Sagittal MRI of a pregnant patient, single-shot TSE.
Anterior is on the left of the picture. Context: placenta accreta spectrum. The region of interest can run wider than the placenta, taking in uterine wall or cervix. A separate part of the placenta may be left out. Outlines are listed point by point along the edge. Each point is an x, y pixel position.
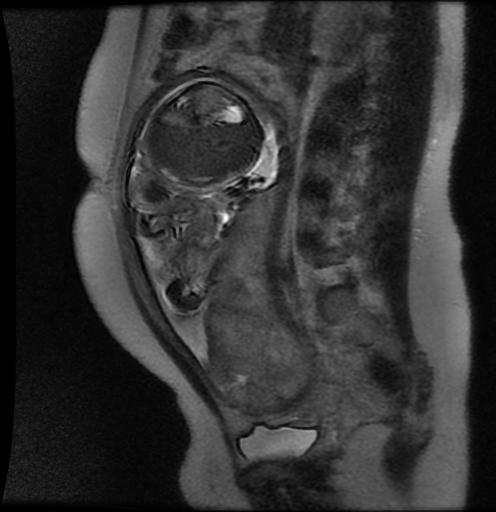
{"placenta accreta region of interest": "outline 284,185 278,267 287,309 312,349 315,377 288,406 253,417 223,400 210,380 206,304 246,204"}
The region takes up about 6% of the picture's area. From top to bottom the region covers roughly 45% of the picture.